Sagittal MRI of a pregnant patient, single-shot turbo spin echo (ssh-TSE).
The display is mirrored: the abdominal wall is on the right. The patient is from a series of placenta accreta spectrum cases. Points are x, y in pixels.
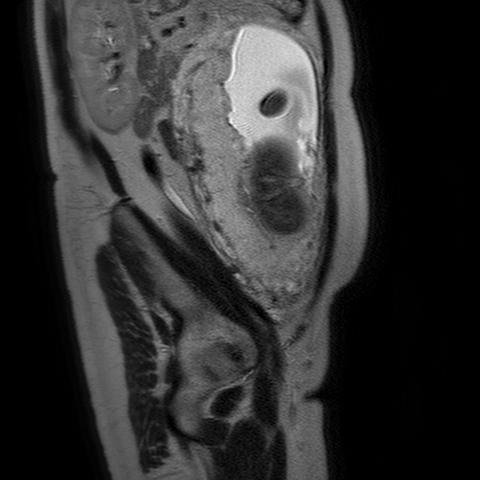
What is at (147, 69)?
Maternal bowel.
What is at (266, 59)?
Amniotic fluid.
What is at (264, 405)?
Hip or thigh muscle.
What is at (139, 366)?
Gluteal muscle.
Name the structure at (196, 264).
Iliopsoas muscle.